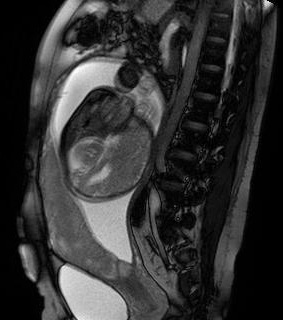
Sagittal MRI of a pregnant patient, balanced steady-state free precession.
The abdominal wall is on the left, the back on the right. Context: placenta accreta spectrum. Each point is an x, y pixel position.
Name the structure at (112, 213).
Amniotic fluid.
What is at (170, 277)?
Rectum or sigmoid colon.
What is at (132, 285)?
Cervix.
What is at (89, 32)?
Maternal bowel.
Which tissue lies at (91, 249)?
Placenta.